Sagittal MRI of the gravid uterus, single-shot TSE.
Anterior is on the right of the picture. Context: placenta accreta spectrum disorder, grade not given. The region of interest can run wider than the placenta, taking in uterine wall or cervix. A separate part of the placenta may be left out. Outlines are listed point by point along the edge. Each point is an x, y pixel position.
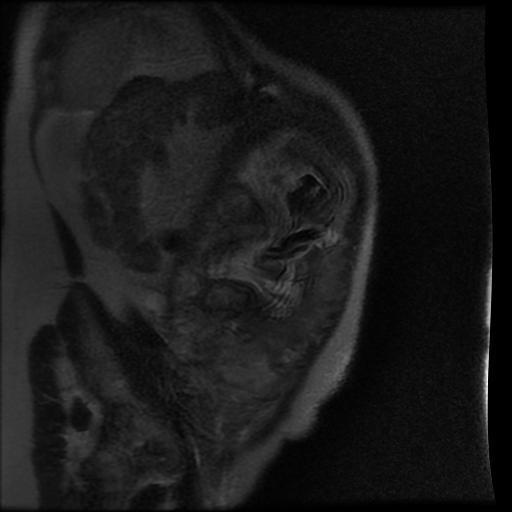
The region of interest for placenta accreta spans about 50% of the picture's height.
Position of the region of interest for placenta accreta: outline (242, 183) (206, 196) (185, 235) (163, 313) (173, 380) (199, 424) (216, 432) (255, 426) (329, 323) (349, 259) (340, 248) (314, 260) (285, 315) (257, 313) (237, 278) (201, 284) (210, 256) (265, 232).